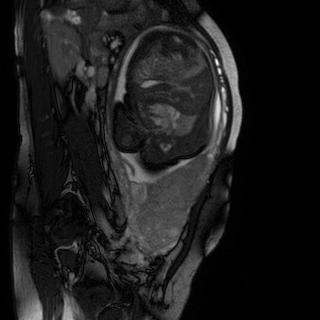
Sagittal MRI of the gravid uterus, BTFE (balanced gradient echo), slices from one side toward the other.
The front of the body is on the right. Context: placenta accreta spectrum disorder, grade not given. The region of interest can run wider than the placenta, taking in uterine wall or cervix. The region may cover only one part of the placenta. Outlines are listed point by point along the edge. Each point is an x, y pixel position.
Image 1: placenta accreta region of interest, outline (208, 154) (153, 184) (138, 186) (130, 182) (123, 190) (124, 210) (135, 242) (148, 253) (166, 253) (177, 241) (189, 209) (219, 159).
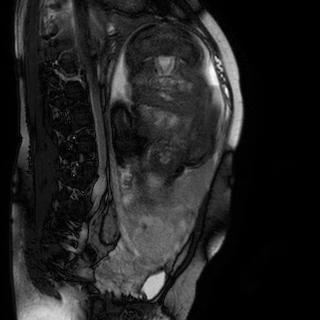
Image 2: region of interest, outline (218, 159) (179, 181) (173, 199) (159, 205) (133, 201) (126, 206) (129, 236) (138, 258) (147, 264) (166, 263) (181, 250) (193, 230).
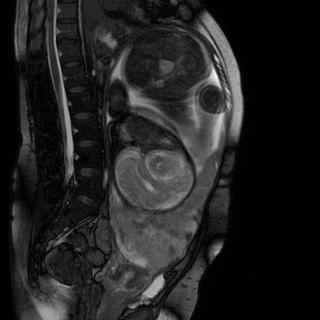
Image 3: region of interest, outline (217, 153) (207, 161) (191, 195) (175, 211) (132, 213) (110, 186) (111, 248) (102, 274) (113, 289) (139, 294) (160, 270) (184, 258) (222, 157).
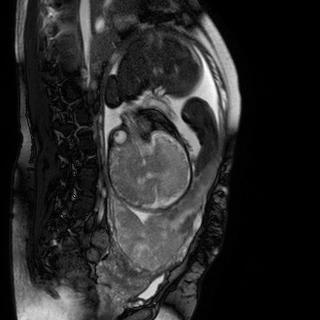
Image 4: region of interest, outline (222, 156) (209, 164) (177, 206) (143, 225) (109, 188) (106, 219) (110, 248) (98, 268) (100, 278) (114, 292) (121, 297) (136, 295) (184, 257) (200, 224) (205, 198).
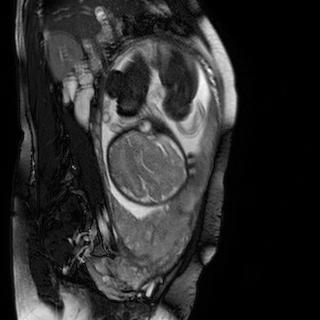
Image 5: region of interest, outline (212, 100) (196, 172) (164, 209) (134, 219) (107, 194) (115, 241) (123, 253) (154, 273) (163, 275) (177, 262) (195, 228) (218, 128).
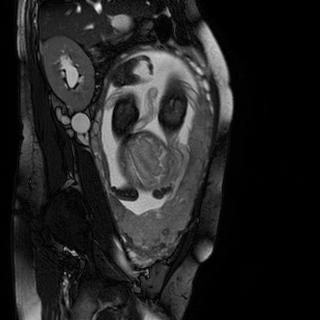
Image 6: region of interest, outline (202, 93) (191, 128) (188, 170) (175, 197) (159, 209) (136, 217) (108, 193) (123, 242) (138, 255) (154, 262) (170, 253) (190, 224) (212, 129) (209, 109).
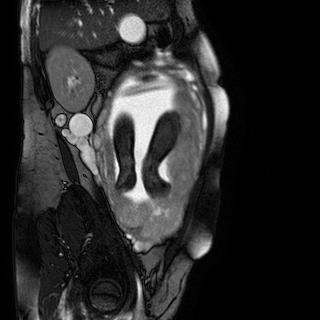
Image 7: region of interest, outline (186, 88) (180, 88) (175, 95) (181, 128) (179, 142) (169, 155) (168, 173) (173, 180) (170, 196) (150, 204) (124, 198) (114, 186) (107, 137) (109, 106) (93, 130) (95, 160) (113, 214) (129, 232) (144, 239) (160, 240) (178, 231) (202, 158) (207, 130) (205, 107) (200, 96).